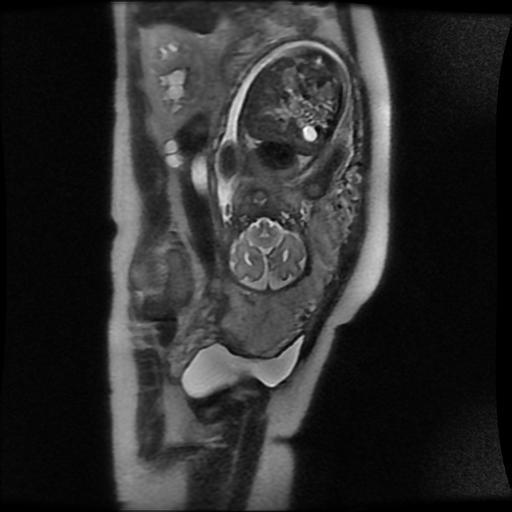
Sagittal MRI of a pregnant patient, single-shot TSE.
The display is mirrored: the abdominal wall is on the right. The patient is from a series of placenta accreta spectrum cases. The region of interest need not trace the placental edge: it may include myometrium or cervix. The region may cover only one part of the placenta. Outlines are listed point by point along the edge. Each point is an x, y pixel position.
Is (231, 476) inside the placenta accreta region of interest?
No.
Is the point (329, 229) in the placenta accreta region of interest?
Yes, it lies within the region.
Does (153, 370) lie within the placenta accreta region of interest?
No, it lies outside the region.
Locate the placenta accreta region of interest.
Placenta accreta region of interest: outline 356,159 335,189 312,210 308,229 311,265 307,276 290,290 266,299 250,299 237,292 228,278 216,235 205,305 206,328 233,353 262,358 279,353 318,309 341,268 357,186.